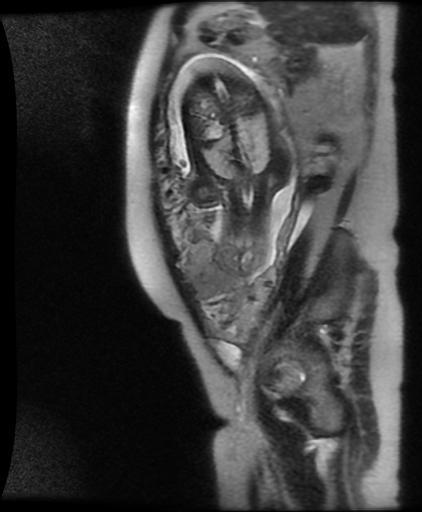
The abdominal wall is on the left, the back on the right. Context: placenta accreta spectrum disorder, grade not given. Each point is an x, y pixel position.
Placental MRI, sagittal, single-shot fast spin echo.
{"maternal liver": "(347, 60)", "fetal trunk": "(252, 133)", "paraspinal muscle": "(359, 147)", "iliopsoas muscle": "(322, 218)", "subcutaneous fat": "(370, 221)", "placenta": "(197, 285) and (242, 324)", "hip or thigh muscle": "(238, 444)"}